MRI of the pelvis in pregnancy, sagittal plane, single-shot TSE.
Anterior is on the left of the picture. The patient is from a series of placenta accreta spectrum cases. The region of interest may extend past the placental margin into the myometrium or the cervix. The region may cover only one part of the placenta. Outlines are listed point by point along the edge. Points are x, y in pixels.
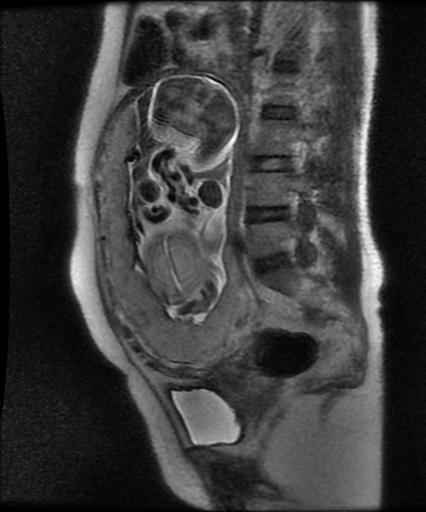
Region of interest for placenta accreta: outline (131, 110) (135, 137) (123, 155) (124, 211) (143, 286) (170, 318) (203, 324) (228, 286) (226, 243) (232, 243) (257, 299) (256, 329) (240, 351) (199, 368) (173, 368) (141, 351) (116, 315) (107, 282) (94, 173) (111, 125).
The region fills about 6% of the picture.